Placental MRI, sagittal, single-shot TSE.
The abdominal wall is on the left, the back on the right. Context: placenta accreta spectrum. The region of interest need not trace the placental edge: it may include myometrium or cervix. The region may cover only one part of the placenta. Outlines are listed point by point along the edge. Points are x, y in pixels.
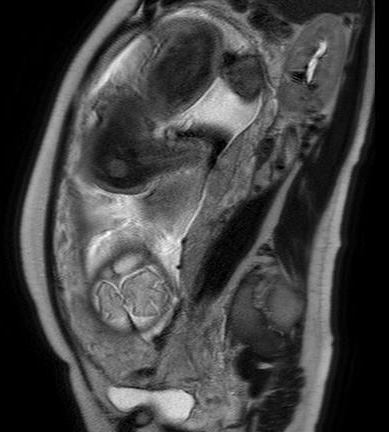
{"placental region of interest": "outline (244, 132) (255, 150) (252, 181) (212, 235) (192, 294) (192, 309) (202, 330) (201, 354) (206, 374) (195, 382) (174, 386) (117, 385) (84, 353) (69, 330) (64, 300) (77, 271) (83, 305) (101, 327) (116, 336) (140, 339) (150, 345) (164, 343) (182, 306) (186, 240) (205, 202) (212, 169) (221, 153)"}
From top to bottom the region covers roughly 60% of the picture. It fills about 7% of the picture.